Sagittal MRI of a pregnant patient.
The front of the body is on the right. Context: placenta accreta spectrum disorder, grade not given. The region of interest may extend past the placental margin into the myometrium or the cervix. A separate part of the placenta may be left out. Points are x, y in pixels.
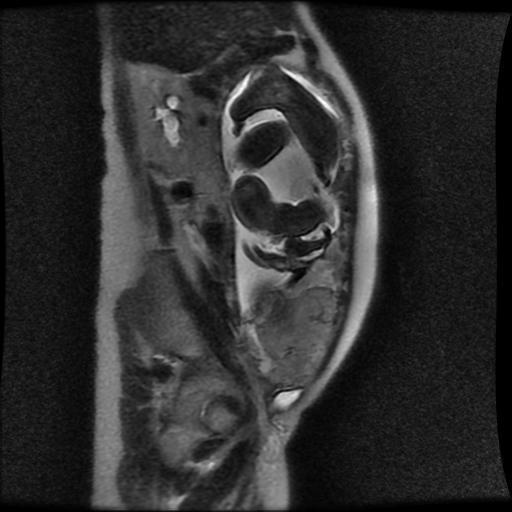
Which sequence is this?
Single-shot turbo spin echo (ssh-TSE).
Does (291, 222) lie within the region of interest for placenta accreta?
No, it is outside.
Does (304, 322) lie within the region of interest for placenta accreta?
Yes.
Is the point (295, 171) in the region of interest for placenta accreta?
No, it is outside.